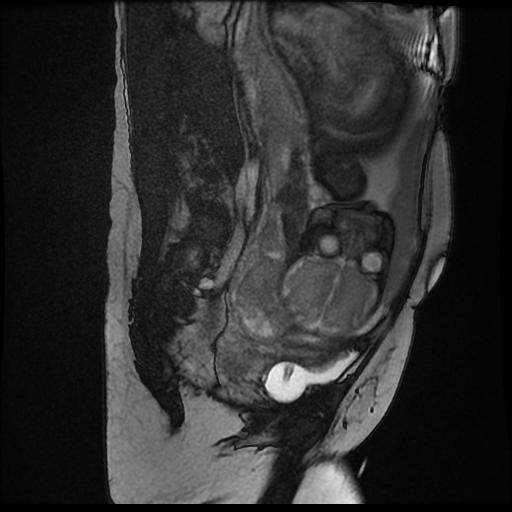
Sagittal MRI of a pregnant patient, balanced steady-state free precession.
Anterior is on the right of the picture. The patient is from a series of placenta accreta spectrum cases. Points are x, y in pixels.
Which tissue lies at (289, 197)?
Placenta.
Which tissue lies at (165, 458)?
Subcutaneous fat.
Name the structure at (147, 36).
Paraspinal muscle.
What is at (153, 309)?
Gluteal muscle.